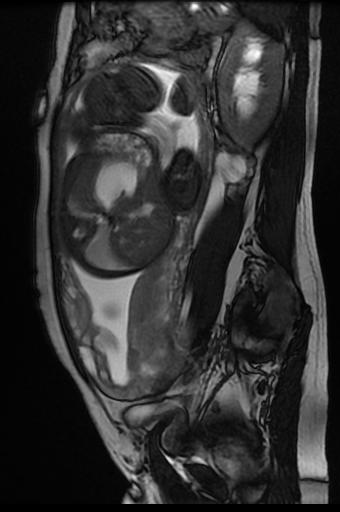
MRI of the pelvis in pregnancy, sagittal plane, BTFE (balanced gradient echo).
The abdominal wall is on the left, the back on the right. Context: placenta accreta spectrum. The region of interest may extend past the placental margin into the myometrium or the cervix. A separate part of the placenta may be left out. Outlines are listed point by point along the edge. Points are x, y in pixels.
Placenta accreta region of interest: outline (190, 233) (172, 336) (189, 359) (168, 389) (151, 396) (132, 396) (129, 340) (136, 280).
Measurements: The region takes up about 4% of the picture's area. It is at most about 30% as thick as it is long.